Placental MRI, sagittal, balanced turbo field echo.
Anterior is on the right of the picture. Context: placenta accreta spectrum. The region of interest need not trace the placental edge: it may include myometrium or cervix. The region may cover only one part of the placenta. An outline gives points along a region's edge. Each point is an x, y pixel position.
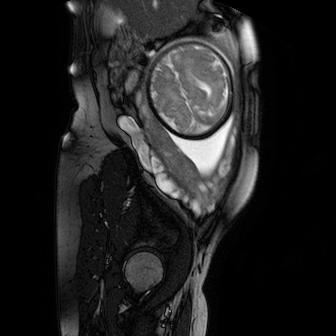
Position of the placental region of interest: outline (141, 83) (135, 105) (151, 149) (171, 178) (187, 196) (195, 196) (199, 172) (173, 143) (153, 115) (143, 98).
- At its thickest the region measures about 20% of its long extent.
- From top to bottom the region covers roughly 35% of the picture.